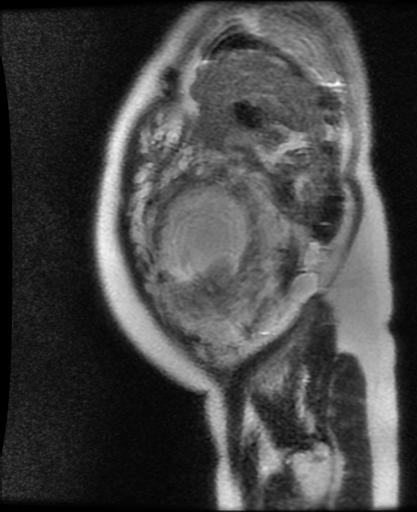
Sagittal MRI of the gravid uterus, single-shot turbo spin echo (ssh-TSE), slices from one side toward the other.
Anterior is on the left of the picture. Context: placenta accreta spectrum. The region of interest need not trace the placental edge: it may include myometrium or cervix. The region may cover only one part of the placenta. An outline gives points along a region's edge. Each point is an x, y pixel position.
Image 1: region of interest for placenta accreta, outline 238,183 263,192 281,214 284,253 276,295 262,319 240,341 221,342 178,325 158,284 216,294 241,275 251,254 251,225.
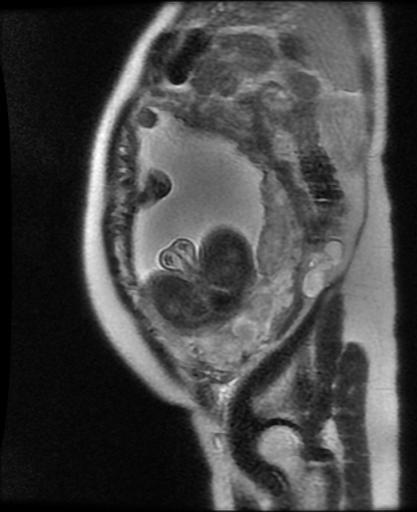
Image 2: region of interest, outline 274,167 300,225 299,288 281,330 267,338 229,381 199,376 160,340 142,313 138,291 143,291 149,305 177,334 218,332 233,319 250,313 266,279 257,261 265,227 266,180.
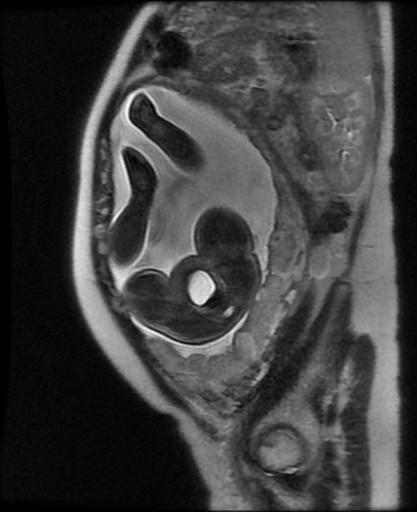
Image 3: region of interest, outline 280,169 289,172 287,178 301,203 305,272 299,295 258,381 233,413 215,415 184,395 137,343 142,337 161,339 183,358 214,359 232,351 268,278 268,253 280,224.
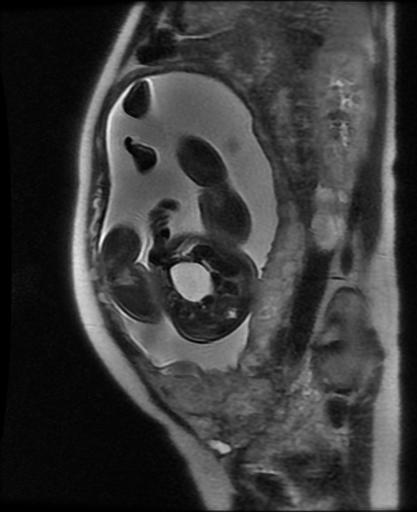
Image 4: region of interest, outline 254,120 265,123 297,199 301,223 300,264 293,295 272,337 269,355 281,382 279,401 253,434 216,441 195,431 163,398 146,374 151,365 160,369 192,364 203,371 229,376 244,370 251,314 267,270 277,222 271,162 256,133.
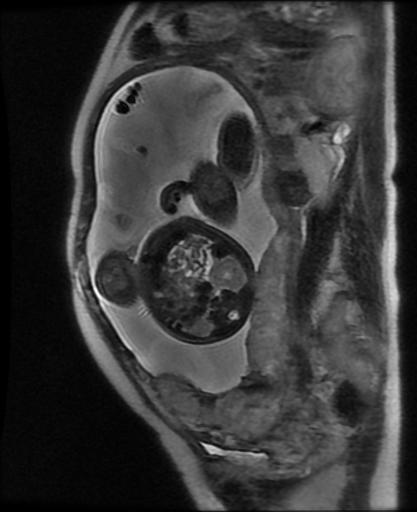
Image 5: region of interest, outline 283,222 292,243 288,310 303,332 311,370 327,393 326,414 337,439 315,454 278,464 263,449 224,450 194,438 155,391 152,379 158,374 173,374 203,392 219,394 238,390 253,376 248,343 251,298 262,256.
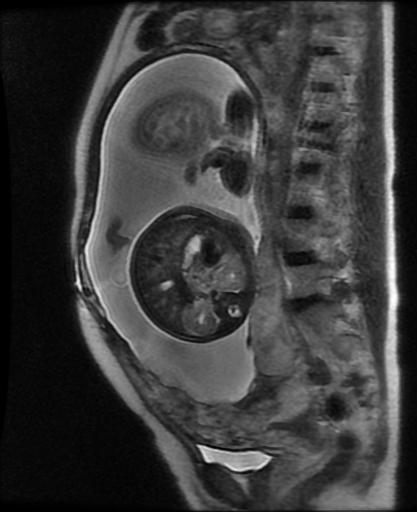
Image 6: region of interest, outline 261,158 265,159 285,307 298,335 302,359 334,430 322,454 311,459 194,443 190,434 171,421 129,365 117,338 156,378 194,401 217,405 246,397 256,380 250,339 263,239 255,185 257,160.
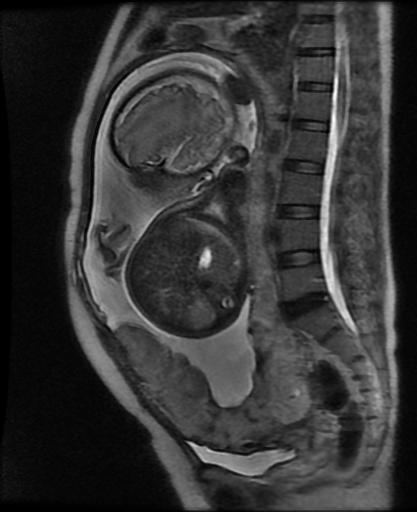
Image 7: region of interest, outline 264,124 269,194 265,227 283,313 294,334 310,349 308,417 313,429 282,445 238,454 200,445 179,430 125,361 114,331 120,325 141,330 168,352 171,360 177,355 184,357 187,367 202,379 213,406 221,410 242,408 259,372 249,325 246,173.
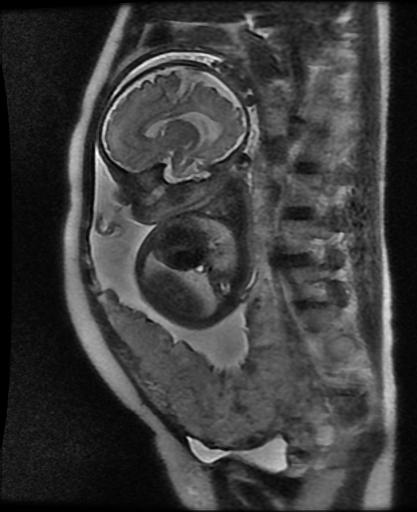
Image 8: region of interest, outline 261,155 271,265 290,334 325,405 325,439 310,450 280,433 250,450 221,450 177,427 97,312 96,291 105,290 111,303 131,309 172,347 189,347 224,374 239,372 251,352 247,309 258,275 254,172.
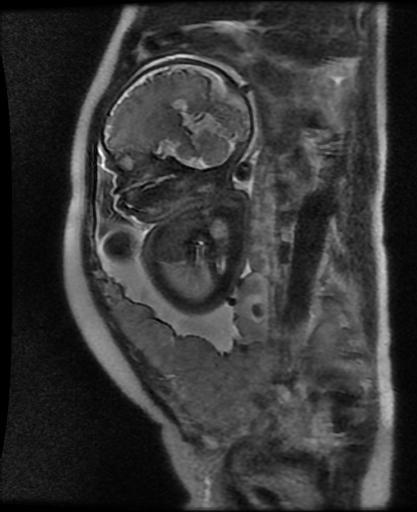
Image 9: region of interest, outline 265,155 272,157 276,191 271,246 281,307 282,369 269,384 262,410 233,436 208,437 190,425 136,353 100,296 97,270 123,300 148,308 150,316 162,321 178,341 198,341 218,353 229,352 241,337 234,304 240,284 253,268 251,211.
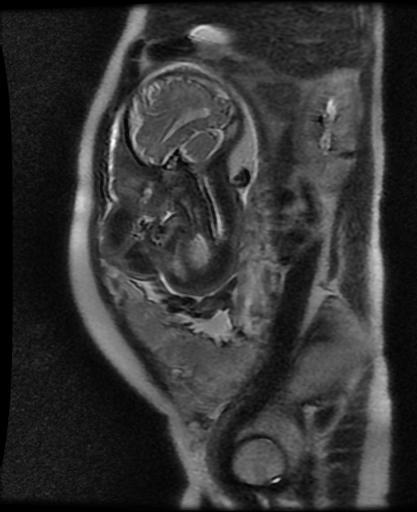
Image 10: region of interest, outline 267,160 281,263 270,343 251,381 198,413 140,348 118,307 112,275 130,281 172,326 222,349 236,344 244,326 233,297 236,265 251,190.
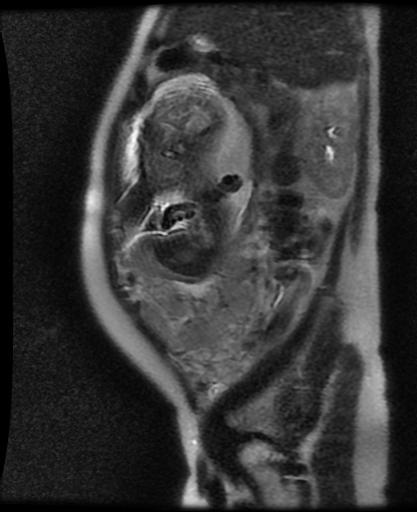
Image 11: region of interest, outline 255,187 271,268 270,312 242,358 211,377 178,358 152,329 117,262 161,279 181,299 199,302 230,262.
The region is largest on image 8.